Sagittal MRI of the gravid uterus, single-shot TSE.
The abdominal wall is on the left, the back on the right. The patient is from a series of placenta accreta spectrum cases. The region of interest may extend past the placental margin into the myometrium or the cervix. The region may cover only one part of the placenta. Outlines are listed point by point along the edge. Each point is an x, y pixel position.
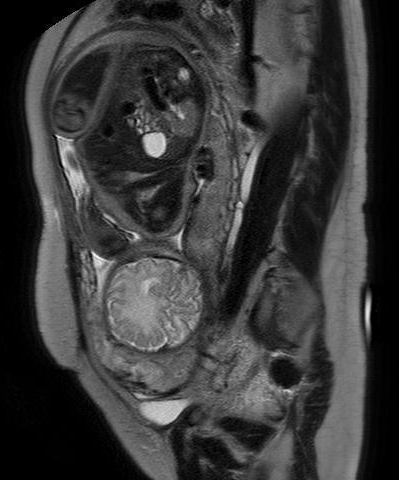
Position of the placenta accreta region of interest: outline 219,100 227,102 236,174 235,200 214,270 217,328 209,354 198,372 178,391 163,398 128,387 100,360 88,330 87,274 88,287 103,326 118,347 136,355 154,356 173,351 200,333 208,316 211,294 204,269 186,251 186,224 203,186 216,172 216,151 210,136 209,114 211,107.
- The region fills about 5% of the picture.